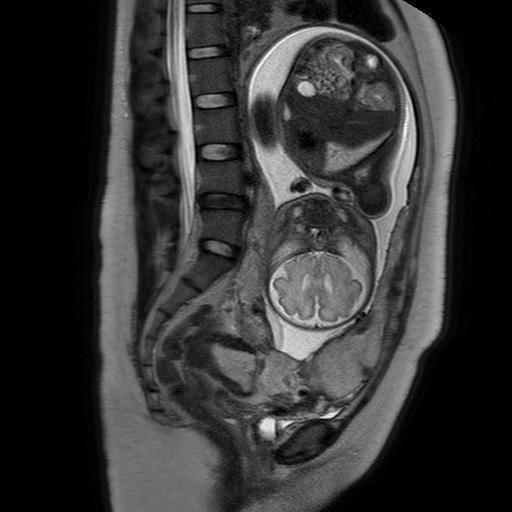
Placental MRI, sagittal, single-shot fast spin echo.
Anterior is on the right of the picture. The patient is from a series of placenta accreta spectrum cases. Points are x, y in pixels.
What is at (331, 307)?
Fetal brain.
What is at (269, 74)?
Amniotic fluid.
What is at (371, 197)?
Fetal limb.
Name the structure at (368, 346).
Placenta.